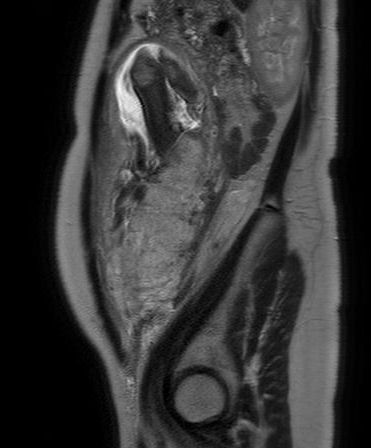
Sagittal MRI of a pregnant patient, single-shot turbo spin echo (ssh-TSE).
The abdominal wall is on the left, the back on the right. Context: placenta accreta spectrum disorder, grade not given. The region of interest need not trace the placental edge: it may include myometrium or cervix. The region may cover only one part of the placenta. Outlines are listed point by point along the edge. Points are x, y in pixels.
Placental region of interest: outline 187,131 204,131 219,141 219,192 182,292 167,315 146,326 126,322 97,263 100,240 109,227 128,226.
The region spans about 45% of the picture's height. It is at most about 40% as thick as it is long.